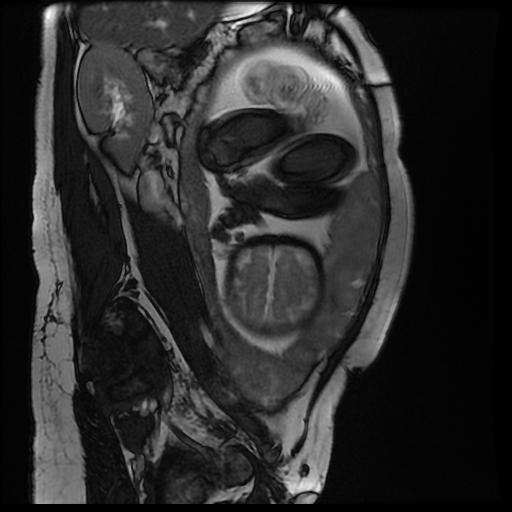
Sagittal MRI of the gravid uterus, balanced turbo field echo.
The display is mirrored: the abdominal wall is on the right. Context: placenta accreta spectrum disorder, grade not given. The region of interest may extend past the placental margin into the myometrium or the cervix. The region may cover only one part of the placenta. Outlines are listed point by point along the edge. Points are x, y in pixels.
The placental region of interest takes up about 6% of the picture's area. It spans about 55% of the picture's height.
{"placental region of interest": "outline (191, 118) (183, 129) (180, 201) (196, 280) (229, 367) (251, 406) (277, 410) (297, 392) (346, 325) (361, 296) (376, 241) (380, 179) (367, 173) (351, 190) (335, 221) (325, 294) (303, 331) (279, 356) (245, 337) (218, 300) (218, 281) (207, 244) (207, 185) (191, 151)"}